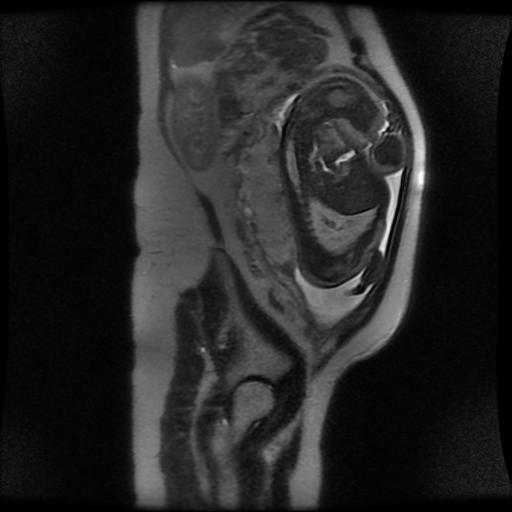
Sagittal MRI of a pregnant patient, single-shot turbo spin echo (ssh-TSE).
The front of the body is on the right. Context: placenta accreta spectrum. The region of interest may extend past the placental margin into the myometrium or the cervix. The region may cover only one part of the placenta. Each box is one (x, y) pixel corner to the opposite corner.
Measurements: The placenta accreta region of interest fills about 2% of the picture.
Placenta accreta region of interest: box (236, 110) to (296, 277).